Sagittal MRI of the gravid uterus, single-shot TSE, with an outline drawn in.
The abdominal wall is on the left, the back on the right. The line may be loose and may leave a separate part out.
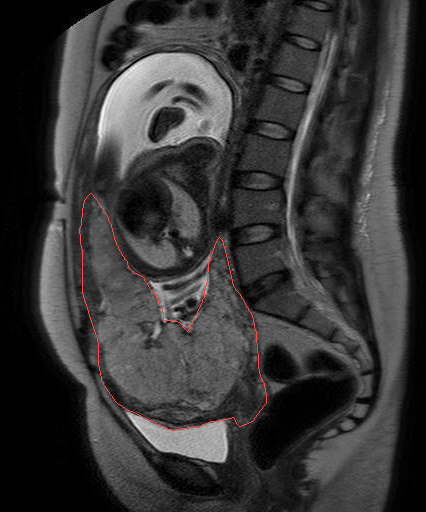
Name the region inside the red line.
The placenta accreta region of interest. It takes up about 10% of the picture's area.